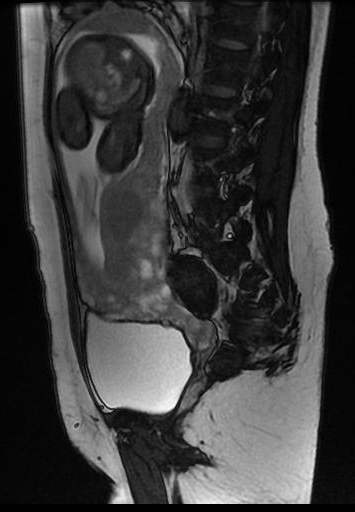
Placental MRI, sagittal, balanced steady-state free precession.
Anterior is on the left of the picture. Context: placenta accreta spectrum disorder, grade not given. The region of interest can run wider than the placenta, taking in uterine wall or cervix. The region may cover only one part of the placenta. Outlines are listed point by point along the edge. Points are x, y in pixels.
From top to bottom the placental region of interest covers roughly 55% of the picture.
Position of the placental region of interest: outline 169,37 178,46 183,62 182,80 166,113 165,234 170,247 165,277 170,298 158,321 109,319 85,304 79,292 76,247 97,271 105,270 108,260 100,229 103,188 129,175 138,164 144,148 144,120 160,80 160,46.